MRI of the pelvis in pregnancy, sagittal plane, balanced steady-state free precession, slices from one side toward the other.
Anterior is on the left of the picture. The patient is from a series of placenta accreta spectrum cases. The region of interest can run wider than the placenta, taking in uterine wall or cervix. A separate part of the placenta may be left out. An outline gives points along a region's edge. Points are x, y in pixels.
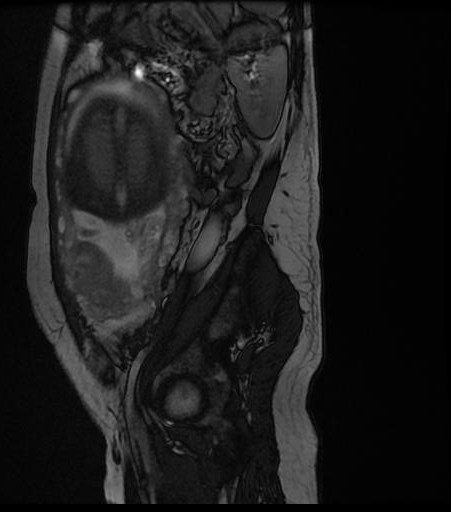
Image 1: placenta accreta region of interest, outline 79,242 95,249 138,295 156,255 157,295 149,317 107,332 94,329 67,277 66,253.
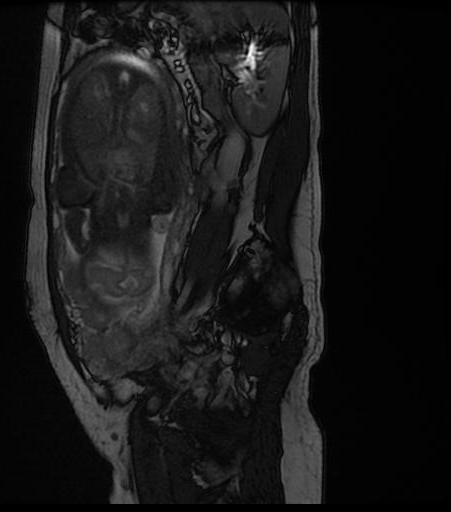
Image 2: region of interest, outline 60,250 81,285 103,308 117,308 130,324 151,318 162,289 181,345 177,362 109,379 94,378 79,359 64,308.
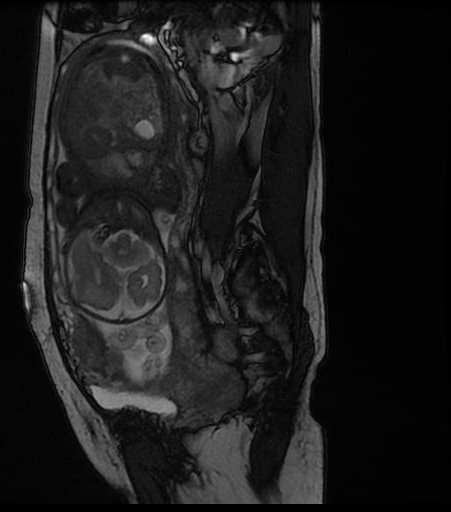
Image 3: region of interest, outline 172,243 200,318 203,351 234,373 241,387 233,409 197,407 139,391 112,392 77,378 76,359 52,288 96,329 115,353 120,368 144,388 169,370 175,349 169,311.
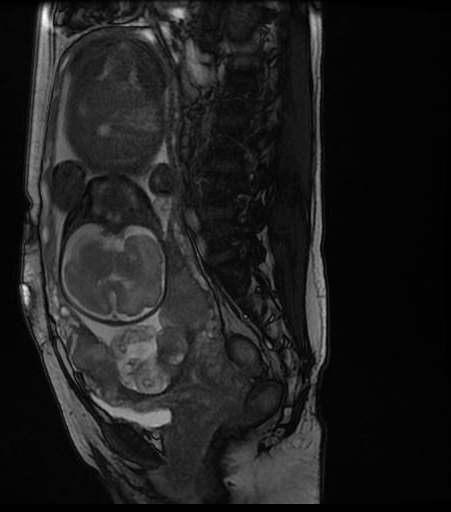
Image 4: region of interest, outline 174,209 202,267 199,279 215,299 231,351 229,393 215,405 182,404 145,411 116,406 81,383 72,371 50,306 46,229 52,241 54,274 66,305 107,346 128,382 152,394 174,379 158,339.
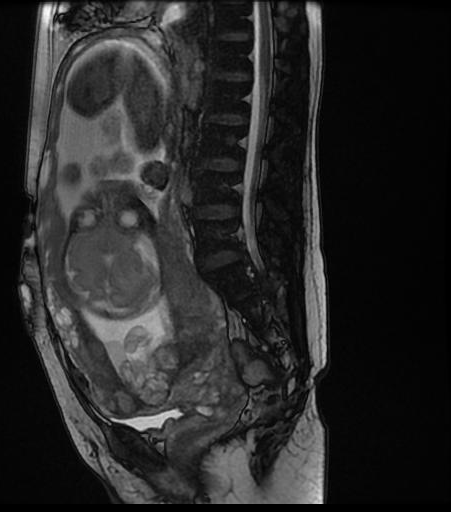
Image 5: region of interest, outline 52,186 66,290 117,374 141,393 157,368 157,349 171,342 159,218 163,200 177,190 191,259 225,308 245,394 237,418 210,417 181,406 151,416 116,418 100,406 48,317 42,199.
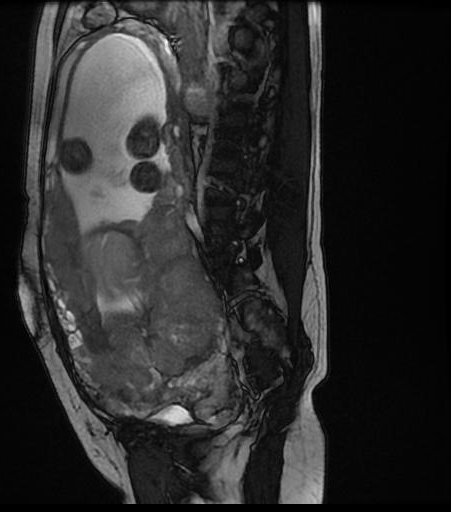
Image 6: region of interest, outline 171,93 189,133 181,220 211,266 237,383 231,412 218,420 183,404 143,418 109,416 92,402 57,310 43,244 55,167 103,323 115,312 134,314 149,303 149,268 139,237 168,176 164,126.
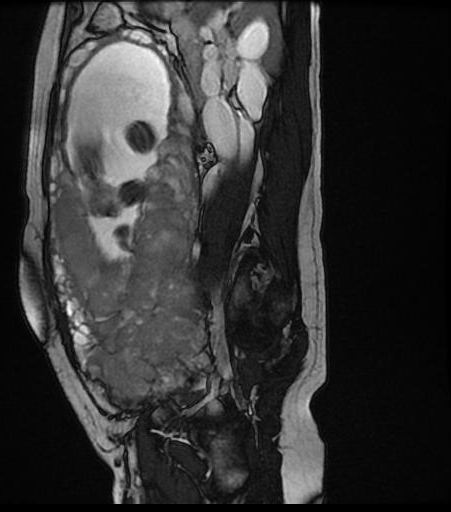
Image 7: region of interest, outline 176,80 191,89 196,198 190,275 212,340 193,379 151,403 123,409 82,374 74,357 56,293 50,210 55,180 65,174 107,258 129,266 139,207 176,120.
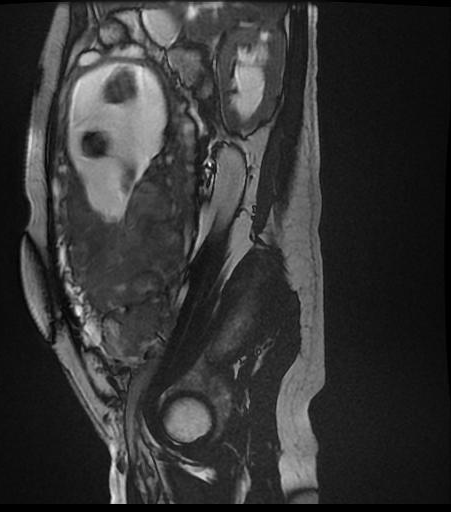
Image 8: region of interest, outline 177,111 186,113 199,135 201,187 193,223 182,233 186,255 165,325 143,353 121,358 83,336 62,280 63,133 92,207 112,222 125,217 129,191 173,132.